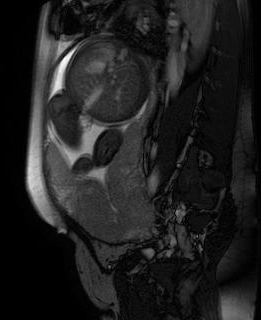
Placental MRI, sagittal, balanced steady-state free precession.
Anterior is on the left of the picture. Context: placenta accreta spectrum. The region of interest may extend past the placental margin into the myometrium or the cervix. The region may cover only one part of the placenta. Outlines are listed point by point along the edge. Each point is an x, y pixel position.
The region of interest for placenta accreta takes up about 9% of the picture's area.
Region of interest for placenta accreta: outline 139,121 147,121 141,163 157,235 116,244 87,233 66,212 50,188 47,146 49,142 55,147 75,178 98,181 115,212 106,172 131,125.